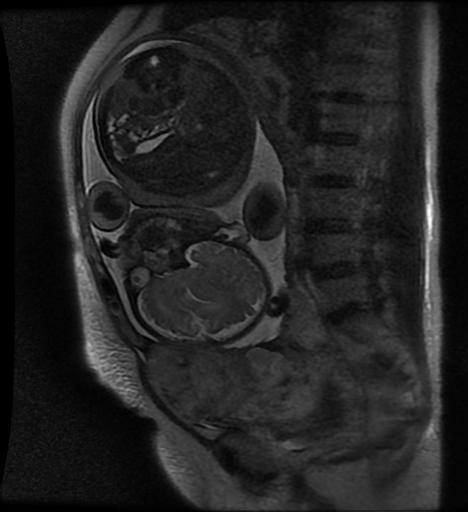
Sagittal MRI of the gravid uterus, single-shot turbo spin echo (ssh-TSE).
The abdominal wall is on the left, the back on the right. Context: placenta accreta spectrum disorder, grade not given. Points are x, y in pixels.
Maternal vertebral body: (304, 119).
Fetal brain: (168, 290).
Subcutaneous fat: (205, 477).